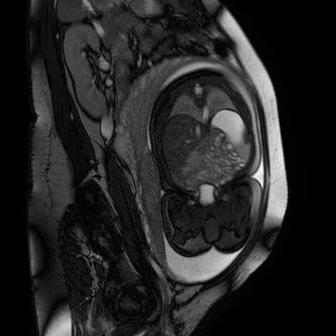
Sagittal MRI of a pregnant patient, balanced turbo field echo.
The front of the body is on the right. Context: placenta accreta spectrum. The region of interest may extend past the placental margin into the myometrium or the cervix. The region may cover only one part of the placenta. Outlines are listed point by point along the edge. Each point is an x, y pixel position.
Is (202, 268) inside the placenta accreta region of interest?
No, it lies outside the region.
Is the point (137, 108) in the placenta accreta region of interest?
No, it is outside.
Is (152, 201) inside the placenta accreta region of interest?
Yes, it is inside.
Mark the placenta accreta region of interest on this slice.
Placenta accreta region of interest: outline 150,151 141,165 141,172 146,211 152,241 154,249 162,264 159,199.